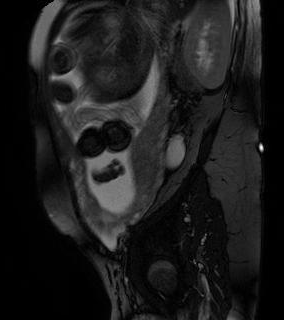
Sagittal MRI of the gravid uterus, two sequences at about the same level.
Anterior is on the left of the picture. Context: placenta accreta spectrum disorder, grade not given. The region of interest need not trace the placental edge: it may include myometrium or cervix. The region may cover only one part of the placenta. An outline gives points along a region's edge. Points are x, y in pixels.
Image 1, balanced SSFP: placenta accreta region of interest, outline 162,78 168,99 162,181 153,201 138,221 125,223 123,232 116,238 116,249 112,250 105,246 85,221 79,208 72,175 72,158 75,156 85,165 86,192 96,199 97,204 110,214 124,213 134,204 133,144 151,116.
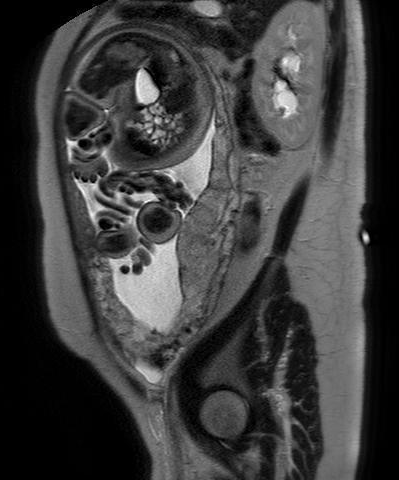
Image 2, single-shot fast spin echo: region of interest, outline 226,124 231,126 236,162 236,211 230,255 215,305 172,355 159,361 139,355 117,337 96,295 75,189 85,203 85,225 94,231 96,249 109,262 110,287 134,321 155,336 164,335 176,327 183,310 179,227 204,194 217,130.